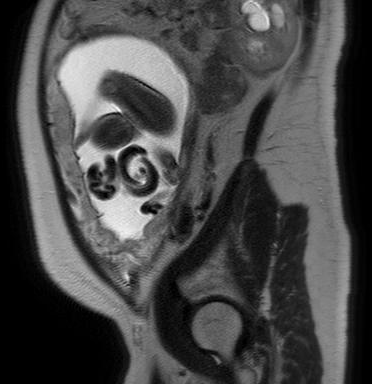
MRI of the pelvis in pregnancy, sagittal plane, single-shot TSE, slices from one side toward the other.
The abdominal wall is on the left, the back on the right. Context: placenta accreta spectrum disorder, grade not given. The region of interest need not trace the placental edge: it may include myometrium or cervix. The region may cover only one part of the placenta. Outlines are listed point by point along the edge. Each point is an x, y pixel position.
Image 1: placental region of interest, outline 50,79 59,88 67,103 73,157 95,224 110,230 118,245 142,239 148,222 159,218 167,210 161,245 148,264 131,269 97,252 74,223 58,178 47,131 44,91.
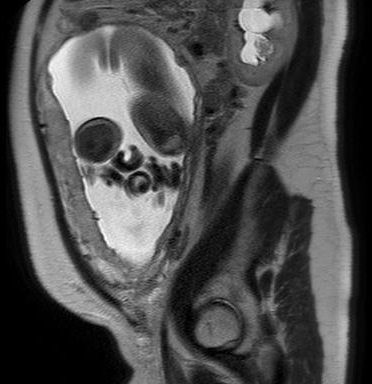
Image 2: region of interest, outline 42,70 66,121 82,194 93,222 111,255 127,264 132,273 129,277 109,283 91,270 70,230 35,107 34,82.
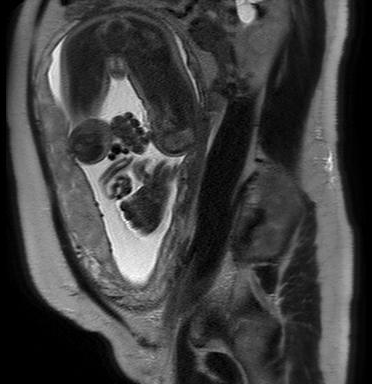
Image 3: region of interest, outline 47,49 49,93 62,114 67,150 99,211 111,260 124,282 116,289 99,286 82,270 54,200 33,109 36,72.
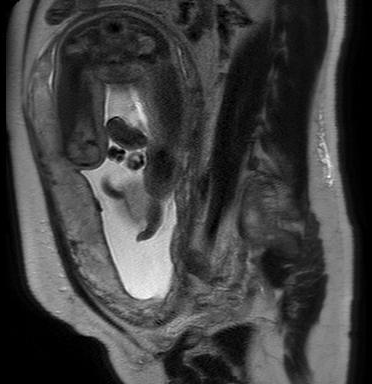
Image 4: region of interest, outline 54,40 47,84 54,109 58,150 64,163 85,179 100,215 101,235 124,292 139,300 164,301 140,319 118,315 96,296 81,274 65,244 42,161 30,134 29,76 38,51 45,43.
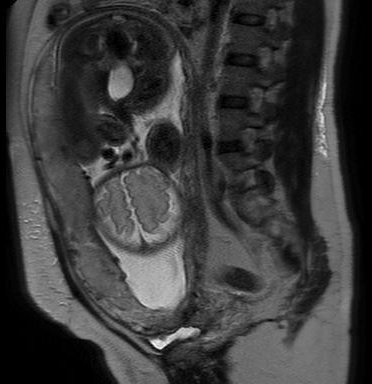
Image 5: region of interest, outline 56,35 51,53 54,107 61,137 88,181 89,221 98,241 140,303 153,310 172,310 185,304 185,313 174,328 153,335 137,332 114,320 95,304 70,268 57,217 42,184 28,118 29,81 35,59 40,49.
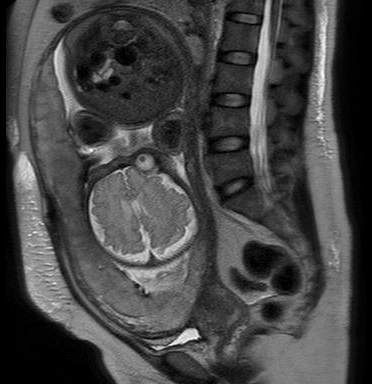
Image 6: region of interest, outline 53,45 49,66 60,93 61,122 79,161 79,210 93,242 141,289 154,294 173,294 187,278 193,252 206,240 214,240 219,281 241,300 245,317 229,331 213,335 190,324 160,338 142,336 115,321 83,292 75,279 54,207 44,186 29,130 28,104 33,81 45,53.
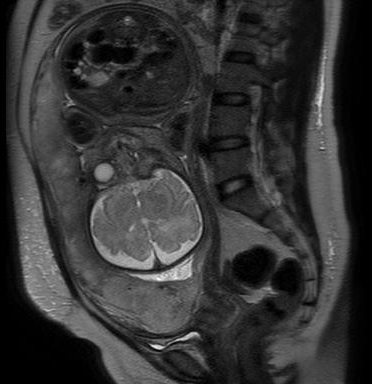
Image 7: region of interest, outline 46,51 63,94 59,132 81,168 81,220 88,245 102,263 140,280 152,283 190,280 195,258 203,249 209,220 191,165 202,172 217,222 219,276 223,285 242,301 245,308 237,325 215,330 198,324 167,336 144,336 116,323 81,288 64,252 53,205 32,144 33,83.
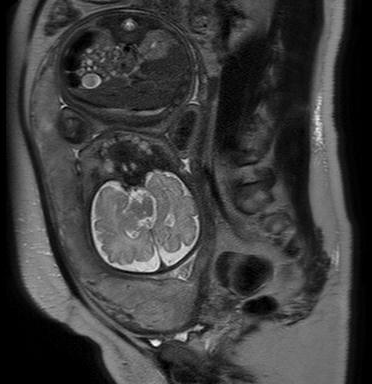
Image 8: region of interest, outline 56,44 53,59 54,87 59,103 56,121 60,140 70,155 81,227 89,255 102,270 119,278 186,282 192,276 208,237 209,256 196,317 177,330 144,332 111,317 90,299 67,265 54,228 50,194 34,145 30,120 31,94 37,71 45,54.
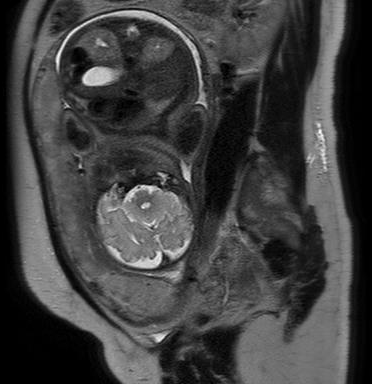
Image 9: region of interest, outline 58,40 52,63 60,104 59,137 76,163 91,245 112,270 124,276 149,277 180,287 178,309 162,319 138,323 104,304 81,278 68,256 57,224 32,112 39,69 49,47.
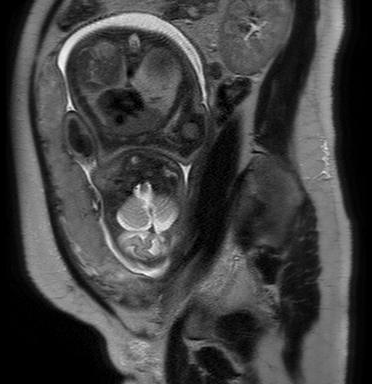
Image 10: region of interest, outline 54,50 63,82 64,153 90,189 103,241 127,271 149,279 153,288 149,299 130,302 105,289 76,261 55,215 34,119 39,74.
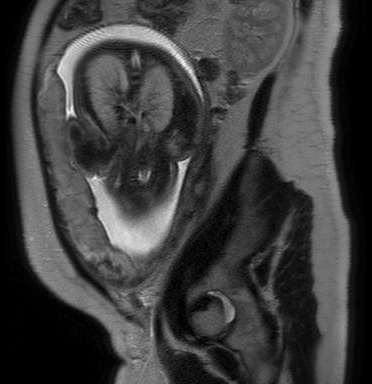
Image 11: region of interest, outline 55,57 53,70 60,80 65,105 63,132 68,156 89,193 91,217 101,226 111,248 124,255 132,267 133,273 126,287 108,284 86,263 60,220 55,205 35,102 41,73.
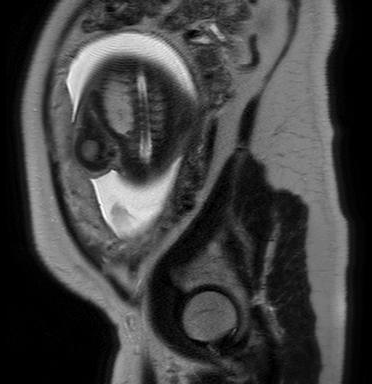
Image 12: region of interest, outline 56,75 64,83 70,103 65,140 70,159 88,181 100,213 117,240 93,244 82,237 66,209 53,166 48,118 48,91.